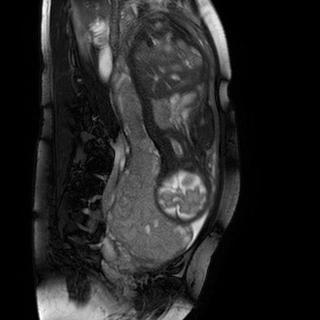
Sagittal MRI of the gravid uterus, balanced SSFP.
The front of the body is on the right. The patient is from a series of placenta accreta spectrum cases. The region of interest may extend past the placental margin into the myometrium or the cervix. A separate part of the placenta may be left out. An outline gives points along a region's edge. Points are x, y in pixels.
Placental region of interest: outline (120, 56) (112, 97) (130, 154) (116, 186) (103, 248) (104, 258) (117, 271) (135, 273) (179, 256) (191, 234) (188, 226) (174, 226) (163, 220) (153, 203) (150, 186) (159, 160) (142, 128) (141, 110).
From top to bottom the region covers roughly 70% of the picture. It takes up about 8% of the picture's area.